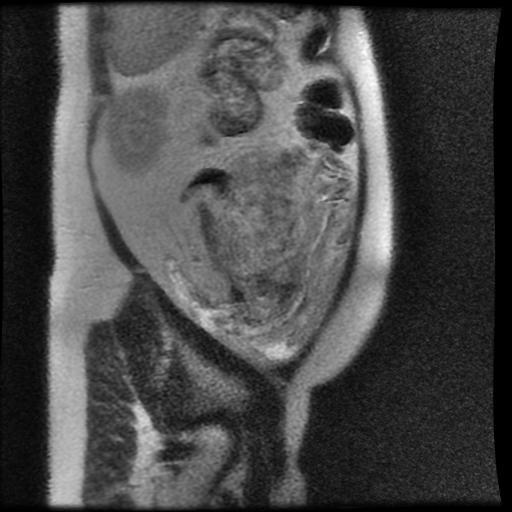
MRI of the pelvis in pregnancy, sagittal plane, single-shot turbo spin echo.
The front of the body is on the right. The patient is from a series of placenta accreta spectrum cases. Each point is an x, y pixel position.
Position of the maternal liver: (136, 59).
Position of the maternal bowel: (317, 122).
Position of the gluteal muscle: (109, 458).